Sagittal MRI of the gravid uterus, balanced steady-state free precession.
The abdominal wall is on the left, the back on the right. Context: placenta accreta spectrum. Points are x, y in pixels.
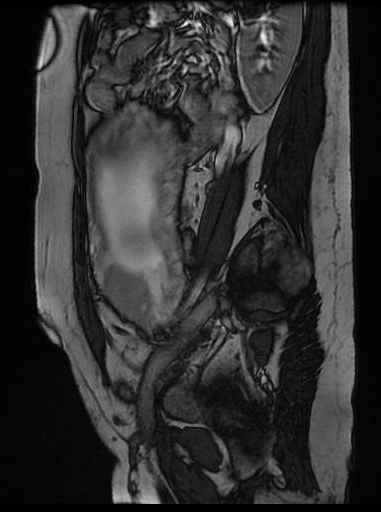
Position of the paraspinal muscle: (297, 131).
Position of the subcutaneous fat: (57, 155) and (57, 217).
Position of the placenta: (124, 283).
Position of the gluteal muscle: (300, 309).